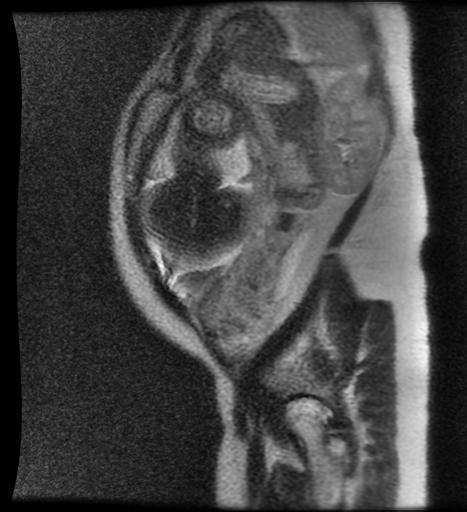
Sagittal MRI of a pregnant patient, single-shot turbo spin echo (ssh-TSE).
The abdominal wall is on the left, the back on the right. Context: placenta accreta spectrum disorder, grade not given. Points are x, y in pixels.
Position of the maternal liver: (332, 42).
Position of the maternal kidney: (368, 150).
Position of the fetal trunk: (190, 211).
Position of the placenta: (253, 324).
Position of the gluteal muscle: (373, 408).
Position of the hip or thigh muscle: (285, 480).